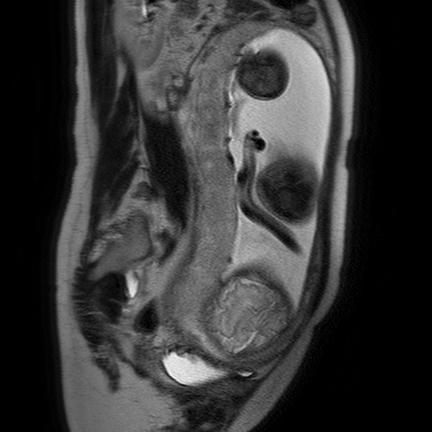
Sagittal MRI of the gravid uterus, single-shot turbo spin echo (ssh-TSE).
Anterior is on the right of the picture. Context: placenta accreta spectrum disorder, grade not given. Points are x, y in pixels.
{"paraspinal muscle": "(99, 30) and (103, 80)", "amniotic fluid": "(310, 93) and (267, 117)", "placenta": "(185, 116)", "rectum or sigmoid colon": "(106, 294)", "fetal brain": "(257, 318)"}